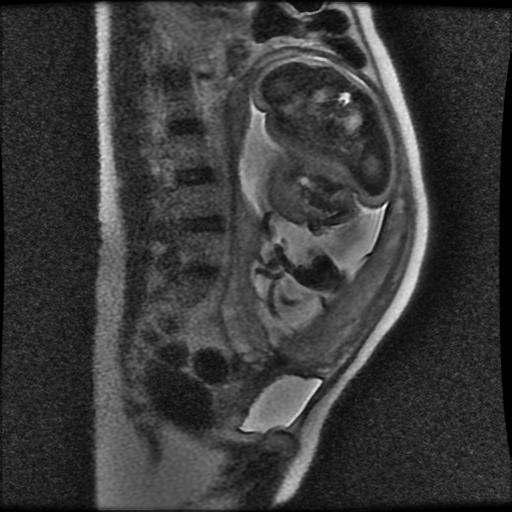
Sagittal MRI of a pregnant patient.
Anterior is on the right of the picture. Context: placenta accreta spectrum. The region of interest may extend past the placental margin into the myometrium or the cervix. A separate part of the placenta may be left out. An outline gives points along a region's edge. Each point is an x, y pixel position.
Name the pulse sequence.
Single-shot turbo spin echo.
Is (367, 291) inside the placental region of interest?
Yes, it lies within the region.
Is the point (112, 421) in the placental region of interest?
No.
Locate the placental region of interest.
Placental region of interest: outline 234,190 231,271 221,316 232,347 252,372 327,370 391,289 405,224 401,201 397,194 376,251 330,308 303,334 271,349 246,271 259,246 258,225.